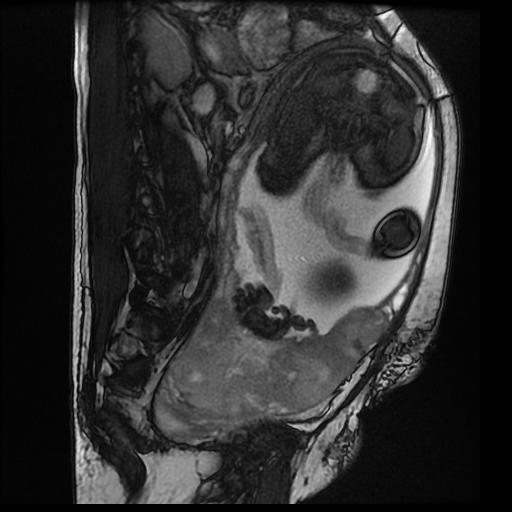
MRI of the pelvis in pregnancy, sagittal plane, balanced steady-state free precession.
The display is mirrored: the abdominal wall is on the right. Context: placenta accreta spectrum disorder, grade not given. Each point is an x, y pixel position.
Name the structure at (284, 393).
Placenta.
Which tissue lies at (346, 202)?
Fetal limb.
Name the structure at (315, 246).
Amniotic fluid.
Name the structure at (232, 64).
Maternal bowel.
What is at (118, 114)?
Paraspinal muscle.